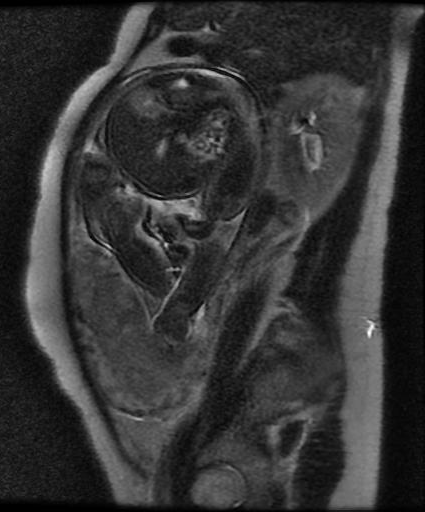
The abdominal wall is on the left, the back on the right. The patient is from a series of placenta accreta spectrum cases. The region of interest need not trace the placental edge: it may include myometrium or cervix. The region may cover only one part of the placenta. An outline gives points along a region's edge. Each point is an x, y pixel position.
MRI of the pelvis in pregnancy, sagittal plane, single-shot turbo spin echo (ssh-TSE).
The placenta accreta region of interest is at most about 40% as thick as it is long.
Placenta accreta region of interest: outline 88,236 146,303 152,338 180,346 197,333 210,341 202,390 187,411 139,417 115,408 93,381 75,339 68,297 69,260.